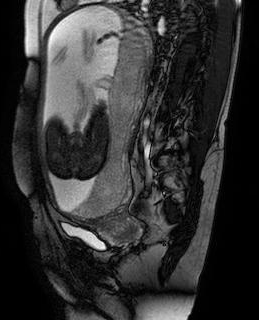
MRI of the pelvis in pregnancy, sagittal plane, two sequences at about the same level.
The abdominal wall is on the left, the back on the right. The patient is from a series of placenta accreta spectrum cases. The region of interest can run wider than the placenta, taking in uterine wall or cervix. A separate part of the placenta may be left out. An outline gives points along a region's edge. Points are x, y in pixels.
Image 1, BTFE (balanced gradient echo): region of interest for placenta accreta, outline 123,10 149,30 154,59 147,99 129,149 133,191 128,212 142,220 144,231 137,243 116,246 65,216 89,197 111,157 110,86 119,63.
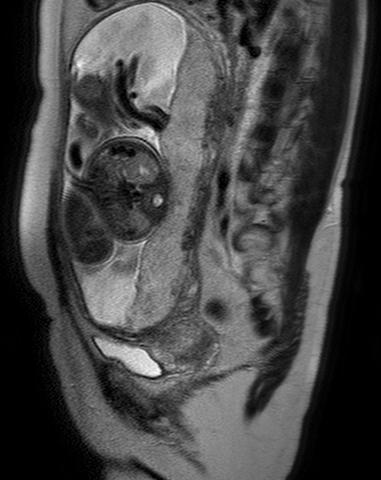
Image 2, single-shot turbo spin echo (ssh-TSE): region of interest, outline 191,16 217,39 226,75 222,123 194,257 195,310 202,319 210,320 214,349 205,365 169,367 130,332 128,314 136,301 147,243 178,206 162,135 170,124 170,106 190,36.